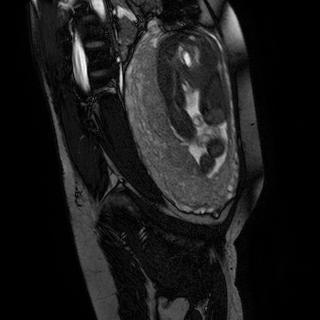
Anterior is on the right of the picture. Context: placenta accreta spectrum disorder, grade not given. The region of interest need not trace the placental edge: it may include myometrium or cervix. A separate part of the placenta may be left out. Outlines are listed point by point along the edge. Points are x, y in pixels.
Placental MRI, sagittal, two sequences at about the same level.
Image 1, balanced steady-state free precession: placenta accreta region of interest, outline 150,28 135,45 124,72 125,108 138,153 154,182 172,202 192,212 213,213 233,199 236,174 227,160 215,177 207,178 169,133 153,83 157,40.
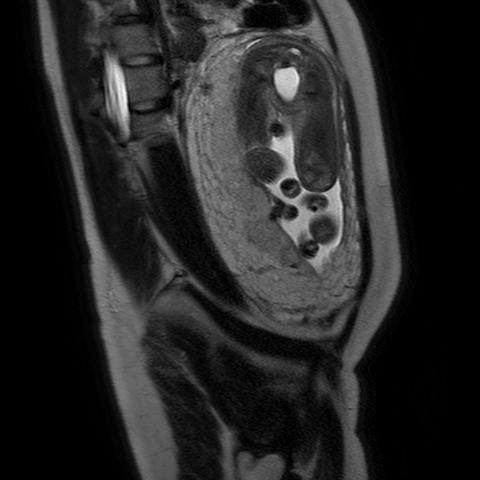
Image 2, single-shot TSE: region of interest, outline 236,35 215,40 198,64 188,97 186,132 202,211 240,292 259,311 283,323 323,319 328,307 317,280 272,221 265,192 238,165.